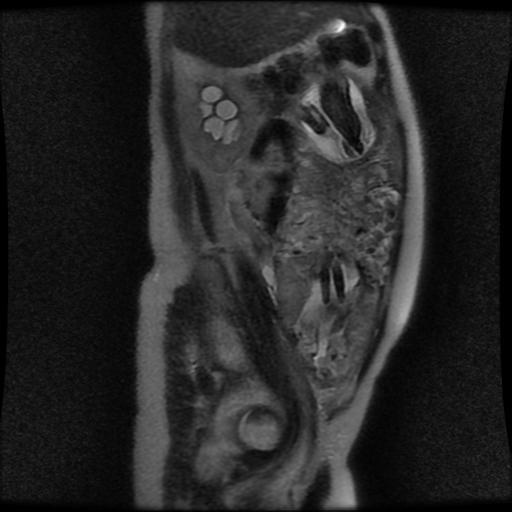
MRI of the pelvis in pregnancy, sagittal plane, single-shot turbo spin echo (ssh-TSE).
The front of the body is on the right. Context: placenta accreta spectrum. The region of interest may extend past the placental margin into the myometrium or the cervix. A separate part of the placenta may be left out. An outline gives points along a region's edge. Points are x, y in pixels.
Placenta accreta region of interest: outline (313, 242) (288, 251) (276, 248) (275, 274) (302, 364) (317, 384) (331, 385) (352, 375) (363, 355) (376, 323) (385, 275) (376, 255) (361, 247) (361, 279) (353, 288) (347, 325) (330, 338) (317, 367) (312, 356) (316, 322) (300, 325) (298, 321) (315, 272) (319, 248).
Measurements: The region spans about 30% of the picture's height.